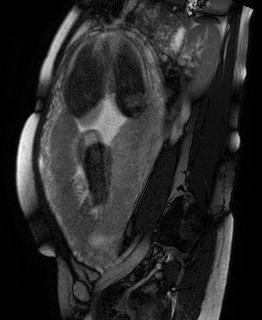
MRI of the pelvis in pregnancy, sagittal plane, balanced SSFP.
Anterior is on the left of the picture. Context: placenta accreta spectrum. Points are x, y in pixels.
Fetal limb: (84, 87).
Placenta: (122, 154) and (77, 221).
Iliopsoas muscle: (171, 155) and (151, 203).
Gluteal muscle: (198, 244).